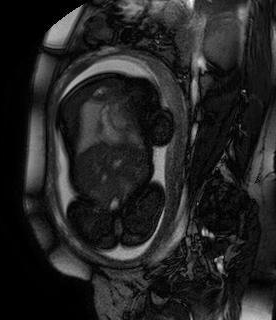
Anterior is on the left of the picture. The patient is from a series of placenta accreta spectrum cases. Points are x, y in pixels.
MRI of the pelvis in pregnancy, sagittal plane, balanced turbo field echo.
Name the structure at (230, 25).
Maternal kidney.
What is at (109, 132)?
Fetal trunk.
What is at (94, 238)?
Fetal limb.
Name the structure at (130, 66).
Amniotic fluid.
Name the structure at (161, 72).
Myometrium.